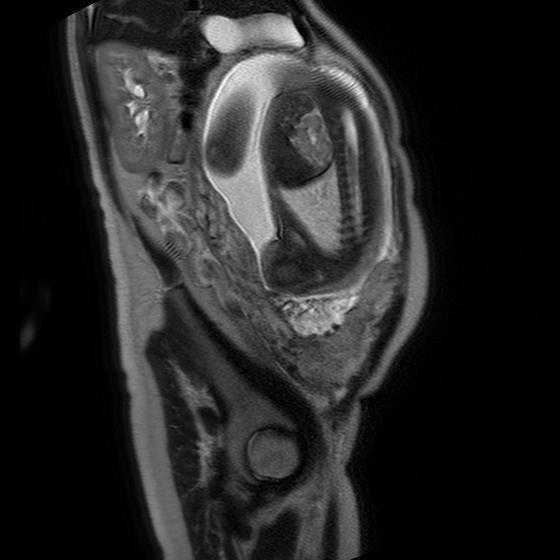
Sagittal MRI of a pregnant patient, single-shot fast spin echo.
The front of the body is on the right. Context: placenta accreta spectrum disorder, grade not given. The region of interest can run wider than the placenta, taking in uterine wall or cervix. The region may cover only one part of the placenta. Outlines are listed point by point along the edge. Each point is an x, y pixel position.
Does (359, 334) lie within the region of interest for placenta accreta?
Yes, it is inside.
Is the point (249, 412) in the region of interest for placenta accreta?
No, it is outside.
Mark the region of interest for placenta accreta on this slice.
Region of interest for placenta accreta: outline (202, 193) (214, 245) (262, 342) (291, 377) (310, 391) (345, 389) (366, 366) (380, 336) (395, 288) (390, 261) (374, 268) (362, 300) (345, 314) (341, 326) (323, 337) (297, 339) (265, 299) (249, 245) (224, 218) (218, 195).